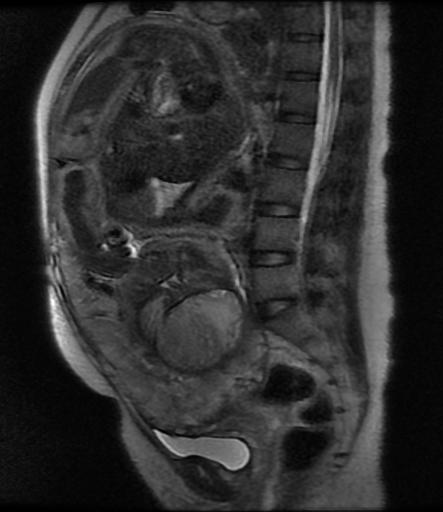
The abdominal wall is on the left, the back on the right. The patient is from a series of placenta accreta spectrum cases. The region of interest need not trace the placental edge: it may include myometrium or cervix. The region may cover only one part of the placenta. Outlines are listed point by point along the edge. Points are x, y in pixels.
MRI of the pelvis in pregnancy, sagittal plane, single-shot turbo spin echo.
- From top to bottom the placental region of interest covers roughly 45% of the picture.
- It takes up about 7% of the picture's area.
Placental region of interest: outline 57,207 66,225 74,267 99,295 115,300 148,368 182,382 208,380 232,361 245,342 251,307 267,353 253,395 256,402 282,407 285,426 277,440 268,443 218,431 174,435 158,428 143,413 87,343 54,279 52,245.